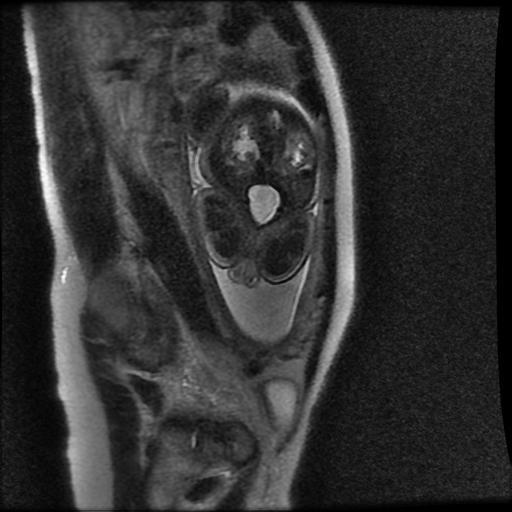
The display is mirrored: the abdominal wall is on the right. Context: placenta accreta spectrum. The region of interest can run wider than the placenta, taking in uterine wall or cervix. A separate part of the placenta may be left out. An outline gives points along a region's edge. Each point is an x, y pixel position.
MRI of the pelvis in pregnancy, sagittal plane, single-shot fast spin echo.
- At its thickest the placental region of interest measures about 10% of its long extent.
- It fills about 2% of the picture.
Position of the placental region of interest: outline (322, 137) (324, 168) (314, 251) (290, 329) (276, 342) (263, 345) (235, 332) (219, 329) (249, 370) (258, 371) (291, 356) (320, 321) (330, 277) (328, 167).